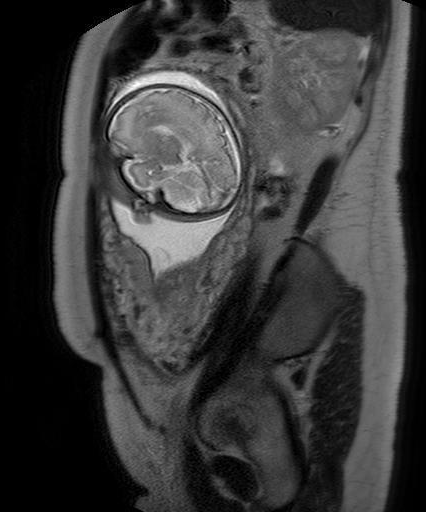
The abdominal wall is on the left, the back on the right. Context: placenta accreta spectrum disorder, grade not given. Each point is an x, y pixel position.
Sagittal MRI of the gravid uterus, single-shot fast spin echo.
Position of the maternal kidney: (300, 112).
Position of the hip bone: (312, 271).
Position of the placenta: (191, 273) and (160, 326).
Position of the iliopsoas muscle: (233, 349).
Position of the gluteal muscle: (334, 415).